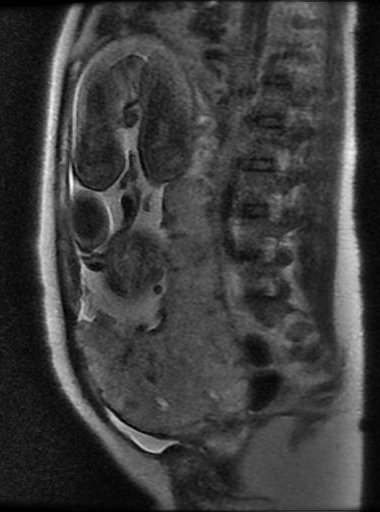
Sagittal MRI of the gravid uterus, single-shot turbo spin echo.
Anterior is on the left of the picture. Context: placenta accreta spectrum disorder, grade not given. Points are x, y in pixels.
Maternal vertebral body: (312, 37) and (312, 230).
Fetal trunk: (105, 156).
Placenta: (135, 348).
Subcutaneous fat: (328, 445).
Cervix: (208, 474).